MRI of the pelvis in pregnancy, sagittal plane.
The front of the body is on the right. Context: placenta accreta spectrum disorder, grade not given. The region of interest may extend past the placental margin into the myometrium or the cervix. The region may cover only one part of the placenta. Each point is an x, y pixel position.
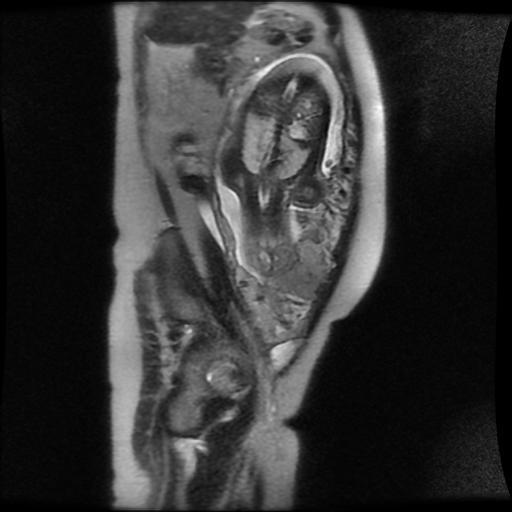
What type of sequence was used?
Single-shot turbo spin echo.
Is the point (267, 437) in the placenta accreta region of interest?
No.
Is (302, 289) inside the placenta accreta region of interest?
Yes.
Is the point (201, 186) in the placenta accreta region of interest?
No.